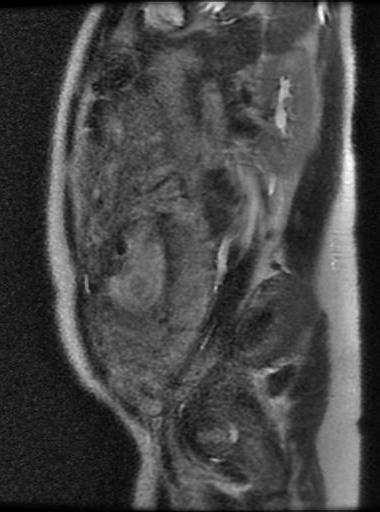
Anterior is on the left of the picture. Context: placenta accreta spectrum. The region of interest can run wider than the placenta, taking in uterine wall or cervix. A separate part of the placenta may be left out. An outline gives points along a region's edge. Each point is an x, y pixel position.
Sagittal MRI of the gravid uterus, single-shot TSE.
- The region of interest for placenta accreta takes up about 6% of the picture's area.
- From top to bottom the region covers roughly 35% of the picture.
Position of the region of interest for placenta accreta: outline 168,217 196,226 213,247 213,293 185,360 167,380 135,389 100,367 85,295 95,295 117,317 151,317 170,293 177,263.